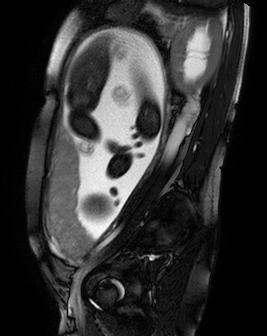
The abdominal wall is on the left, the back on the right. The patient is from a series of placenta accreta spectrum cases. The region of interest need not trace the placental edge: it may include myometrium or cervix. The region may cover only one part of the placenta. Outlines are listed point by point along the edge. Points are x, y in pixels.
Sagittal MRI of a pregnant patient, balanced SSFP.
{"region of interest for placenta accreta": "outline 56,126 65,132 76,160 75,212 85,232 95,240 82,262 56,258 44,230 43,191"}
The region is at most about 30% as thick as it is long. It takes up about 5% of the picture's area.